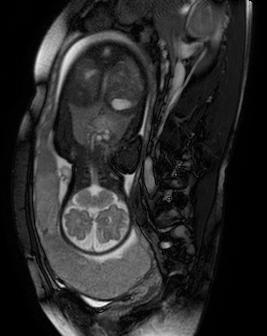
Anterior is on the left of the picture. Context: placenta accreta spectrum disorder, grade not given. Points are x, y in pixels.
Sagittal MRI of a pregnant patient, balanced steady-state free precession.
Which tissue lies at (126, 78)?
Fetal trunk.
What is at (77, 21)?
Maternal bowel.
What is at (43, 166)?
Placenta.
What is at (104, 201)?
Fetal brain.